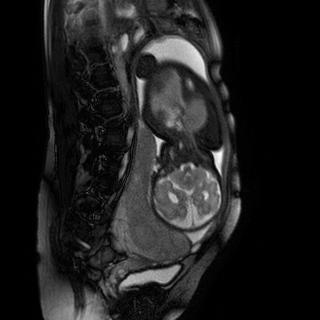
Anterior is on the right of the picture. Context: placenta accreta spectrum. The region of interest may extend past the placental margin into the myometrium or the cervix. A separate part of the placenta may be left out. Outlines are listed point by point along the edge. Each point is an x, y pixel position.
Sagittal MRI of a pregnant patient, balanced steady-state free precession.
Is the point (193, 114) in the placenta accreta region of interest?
No, it lies outside the region.
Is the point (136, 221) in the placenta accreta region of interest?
Yes, it lies within the region.
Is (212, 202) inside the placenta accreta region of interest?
No, it lies outside the region.
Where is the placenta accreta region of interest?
Placenta accreta region of interest: outline 139,127 136,130 131,174 112,226 112,243 117,250 128,252 142,262 165,264 186,254 190,250 190,242 180,233 170,231 149,209 147,184 156,149 152,136.